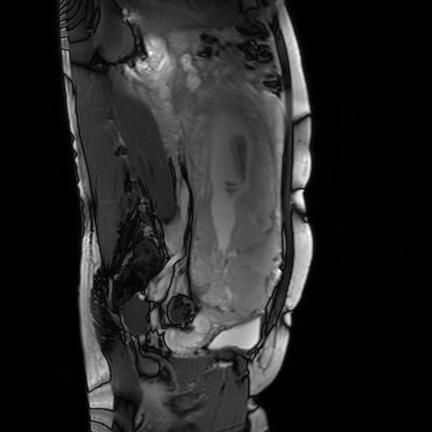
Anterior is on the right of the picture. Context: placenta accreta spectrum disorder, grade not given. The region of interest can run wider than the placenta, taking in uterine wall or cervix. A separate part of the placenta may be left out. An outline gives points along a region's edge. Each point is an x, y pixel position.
MRI of the pelvis in pregnancy, sagittal plane, BTFE (balanced gradient echo), slices from one side toward the other.
Image 1: placental region of interest, outline (259, 157) (251, 185) (237, 201) (225, 257) (212, 230) (206, 173) (197, 188) (189, 275) (191, 292) (203, 310) (190, 336) (195, 344) (261, 314) (281, 277) (280, 180) (273, 163).
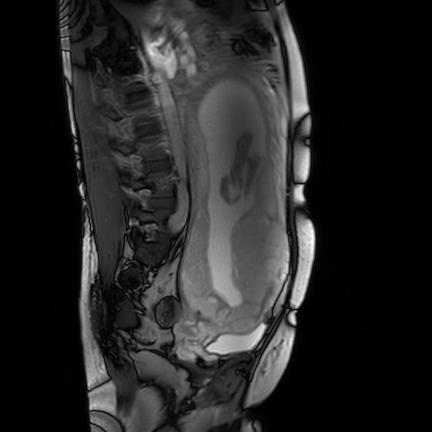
Image 2: region of interest, outline (272, 158) (259, 181) (257, 203) (240, 219) (231, 241) (232, 279) (244, 293) (233, 309) (209, 288) (204, 161) (179, 269) (183, 310) (175, 327) (178, 338) (204, 348) (216, 334) (253, 328) (276, 301) (288, 277) (289, 241) (284, 179).
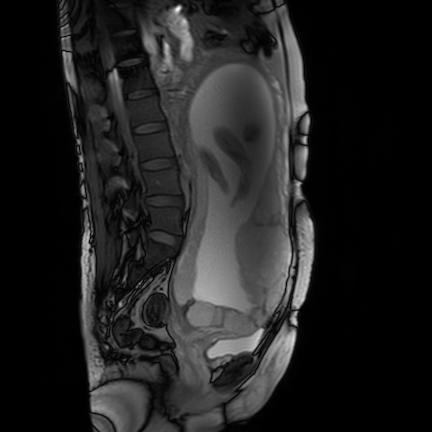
Image 3: region of interest, outline (272, 166) (266, 185) (239, 233) (240, 258) (265, 299) (251, 311) (223, 304) (197, 305) (189, 299) (191, 257) (204, 210) (199, 172) (193, 184) (185, 249) (169, 275) (172, 308) (165, 326) (193, 345) (248, 332) (266, 318) (273, 306) (275, 310) (283, 296) (291, 258) (290, 216) (287, 198) (281, 184) (278, 192) (279, 179).
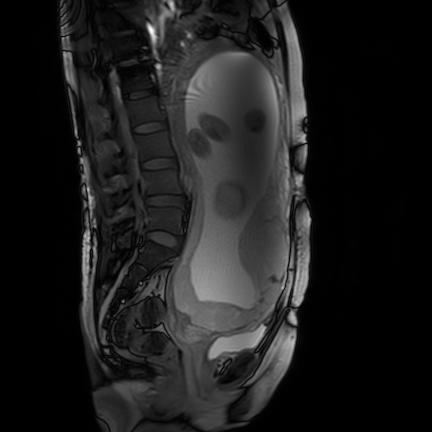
Image 4: region of interest, outline (279, 170) (273, 171) (266, 196) (241, 233) (240, 252) (259, 288) (259, 302) (251, 308) (197, 300) (188, 268) (190, 254) (200, 237) (201, 196) (193, 209) (185, 241) (170, 269) (166, 286) (168, 323) (175, 337) (186, 345) (206, 346) (228, 331) (242, 329) (257, 321) (274, 301) (289, 256) (288, 202) (284, 177).
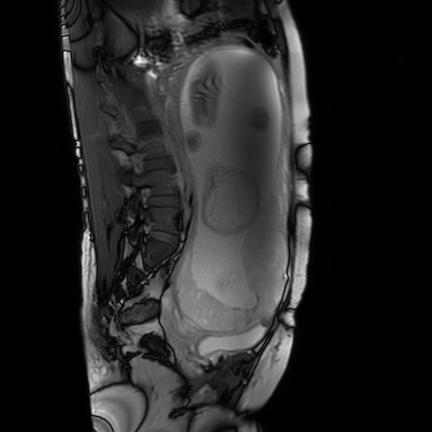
Image 5: region of interest, outline (273, 198) (251, 225) (244, 245) (245, 270) (251, 290) (258, 297) (253, 310) (227, 308) (196, 289) (190, 270) (194, 224) (188, 228) (183, 249) (166, 283) (159, 316) (178, 345) (190, 343) (199, 335) (244, 332) (278, 305) (287, 279) (288, 261) (285, 224).
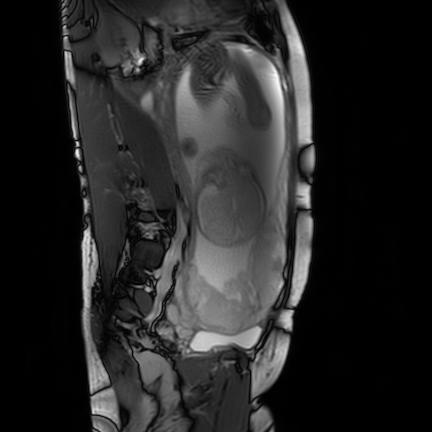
Image 6: region of interest, outline (273, 211) (253, 243) (251, 276) (255, 299) (247, 306) (223, 300) (187, 262) (179, 272) (166, 317) (157, 322) (166, 339) (185, 340) (198, 330) (234, 333) (260, 322) (284, 284) (287, 236).
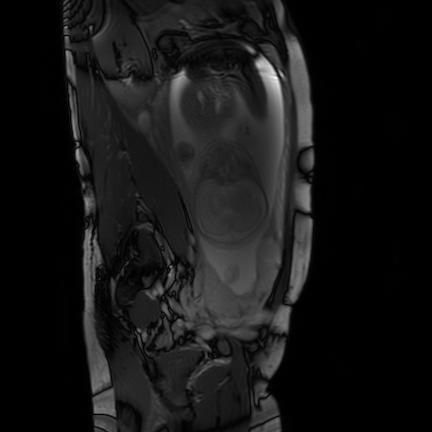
Image 7: region of interest, outline (272, 215) (259, 244) (257, 283) (252, 296) (241, 297) (234, 294) (206, 264) (200, 266) (196, 280) (196, 299) (202, 312) (221, 327) (235, 326) (244, 319) (255, 317) (272, 289) (281, 254) (281, 245) (274, 234).